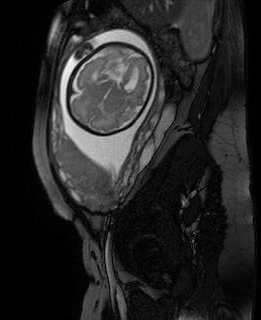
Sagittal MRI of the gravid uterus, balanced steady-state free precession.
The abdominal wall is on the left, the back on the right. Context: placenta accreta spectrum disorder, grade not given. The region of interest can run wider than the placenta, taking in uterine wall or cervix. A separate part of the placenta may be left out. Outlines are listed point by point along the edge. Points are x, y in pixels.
Region of interest for placenta accreta: outline 61,134 73,143 80,154 112,177 119,202 113,211 89,209 77,201 65,187 55,169 52,153 52,146.
- The region fills about 3% of the picture.